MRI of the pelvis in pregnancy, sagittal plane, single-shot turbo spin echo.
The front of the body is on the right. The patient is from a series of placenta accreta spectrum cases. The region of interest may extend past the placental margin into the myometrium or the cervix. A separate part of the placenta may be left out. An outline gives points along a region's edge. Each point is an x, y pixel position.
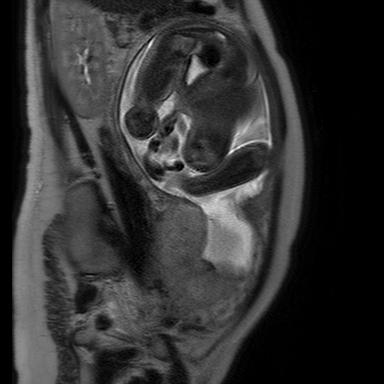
The placental region of interest is at most about 50% as thick as it is long. It spans about 35% of the picture's height.
Position of the placental region of interest: outline 173,199 161,216 155,241 158,294 164,313 182,327 208,327 243,302 251,275 223,277 204,261 204,214.